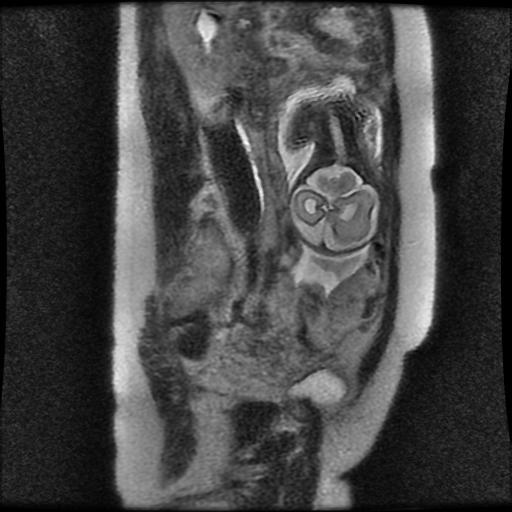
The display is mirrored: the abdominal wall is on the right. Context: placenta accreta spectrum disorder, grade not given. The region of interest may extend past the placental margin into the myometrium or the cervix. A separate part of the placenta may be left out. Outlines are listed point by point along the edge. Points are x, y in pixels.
Sagittal MRI of a pregnant patient, single-shot fast spin echo.
Region of interest for placenta accreta: outline 369,264 327,293 321,286 294,286 289,275 277,273 254,339 264,367 285,374 325,358 369,323 382,297 381,270.
The region takes up about 3% of the picture's area. At its thickest the region measures about 50% of its long extent.